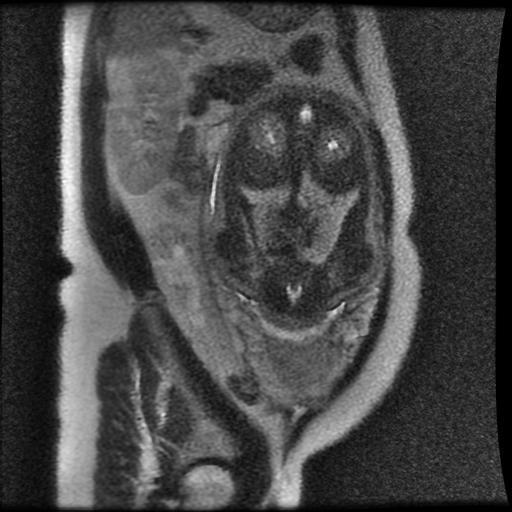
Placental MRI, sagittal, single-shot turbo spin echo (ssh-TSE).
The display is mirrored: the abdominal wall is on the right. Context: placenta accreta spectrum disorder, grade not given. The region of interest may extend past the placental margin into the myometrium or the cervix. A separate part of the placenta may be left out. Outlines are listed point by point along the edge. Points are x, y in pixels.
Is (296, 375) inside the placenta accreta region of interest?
Yes, it lies within the region.
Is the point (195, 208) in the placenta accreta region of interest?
No.
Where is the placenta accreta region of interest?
Placenta accreta region of interest: outline (338, 315) (321, 335) (305, 343) (263, 331) (260, 374) (282, 403) (307, 404) (348, 362) (352, 331).